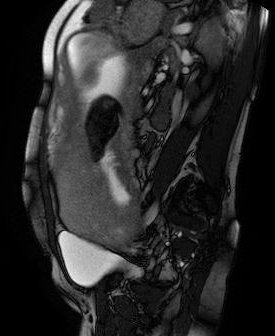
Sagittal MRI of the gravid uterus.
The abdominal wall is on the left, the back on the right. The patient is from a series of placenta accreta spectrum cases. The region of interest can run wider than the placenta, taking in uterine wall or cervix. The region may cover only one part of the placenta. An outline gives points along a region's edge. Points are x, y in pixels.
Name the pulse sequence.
Balanced steady-state free precession.
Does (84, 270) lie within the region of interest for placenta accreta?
No, it is outside.
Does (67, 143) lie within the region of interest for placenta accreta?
Yes, it is inside.
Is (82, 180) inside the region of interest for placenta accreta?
Yes.
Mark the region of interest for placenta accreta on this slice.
Region of interest for placenta accreta: outline (64, 50) (72, 83) (83, 110) (83, 132) (89, 152) (113, 203) (120, 207) (130, 204) (131, 194) (116, 172) (119, 160) (115, 142) (126, 113) (125, 93) (133, 66) (137, 77) (135, 168) (142, 224) (128, 248) (114, 251) (68, 230) (60, 222) (49, 170) (48, 127) (49, 110).